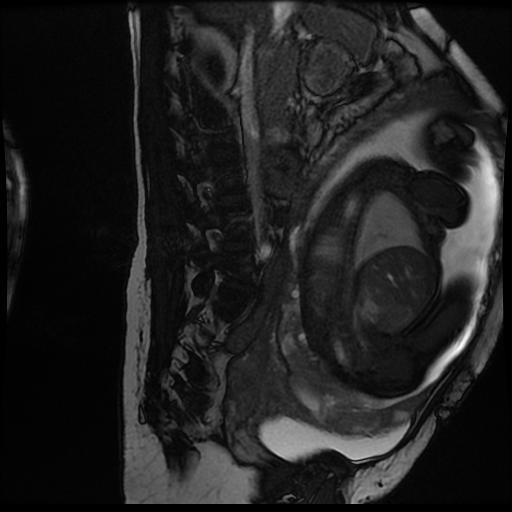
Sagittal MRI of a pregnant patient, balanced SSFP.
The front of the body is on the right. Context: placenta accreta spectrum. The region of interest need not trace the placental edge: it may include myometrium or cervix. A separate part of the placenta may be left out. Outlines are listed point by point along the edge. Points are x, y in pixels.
- From top to bottom the region of interest for placenta accreta covers roughly 35% of the picture.
Region of interest for placenta accreta: outline (292, 252) (275, 276) (267, 313) (227, 372) (230, 391) (248, 419) (279, 415) (331, 436) (382, 437) (420, 412) (435, 390) (383, 406) (324, 378) (304, 347).